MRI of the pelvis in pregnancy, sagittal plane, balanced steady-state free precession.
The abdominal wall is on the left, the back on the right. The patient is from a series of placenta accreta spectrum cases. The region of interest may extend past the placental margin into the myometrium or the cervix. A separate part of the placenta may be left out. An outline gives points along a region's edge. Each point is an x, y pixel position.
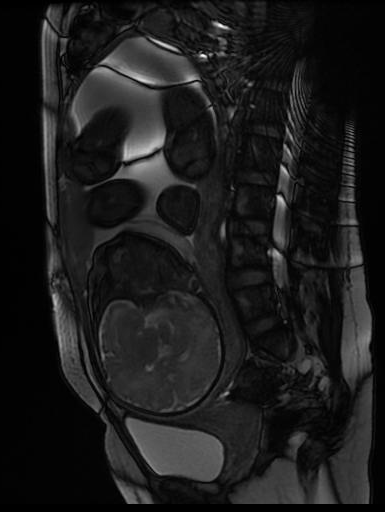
The placenta accreta region of interest fills about 4% of the picture.
Position of the placenta accreta region of interest: outline 225,128 235,130 235,137 223,207 219,262 223,301 239,339 245,363 227,387 233,409 244,413 252,426 245,448 226,437 206,433 178,422 206,409 220,389 226,356 220,318 199,266 195,244 199,225 198,186 215,163.